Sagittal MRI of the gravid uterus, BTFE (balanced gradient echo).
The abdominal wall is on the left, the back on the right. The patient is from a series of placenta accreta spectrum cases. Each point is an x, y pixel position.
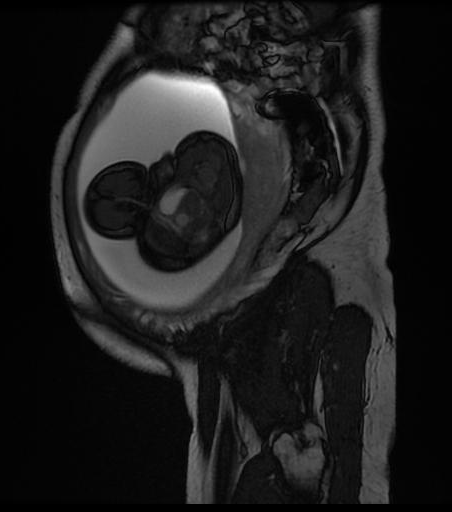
Maternal bowel: (240, 29).
Placenta: (273, 156) and (253, 212).
Fetal limb: (149, 189).
Subcutaneous fat: (347, 252) and (373, 425).
Amniotic fluid: (196, 280).
Gluteal muscle: (349, 373).